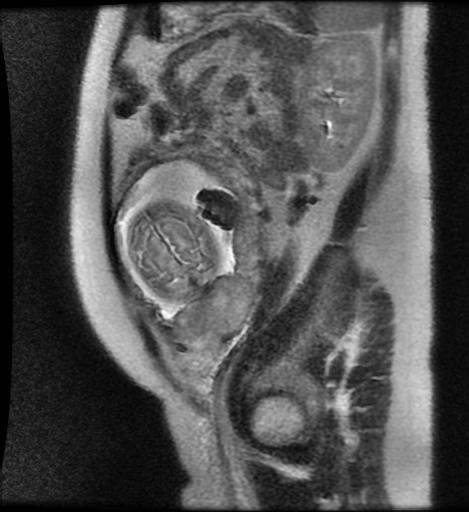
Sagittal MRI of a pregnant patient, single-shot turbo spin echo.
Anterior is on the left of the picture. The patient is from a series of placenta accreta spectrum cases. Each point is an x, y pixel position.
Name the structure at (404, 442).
Subcutaneous fat.
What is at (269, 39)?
Maternal bowel.
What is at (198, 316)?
Placenta.
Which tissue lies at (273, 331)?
Iliopsoas muscle.
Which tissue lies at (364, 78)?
Maternal liver.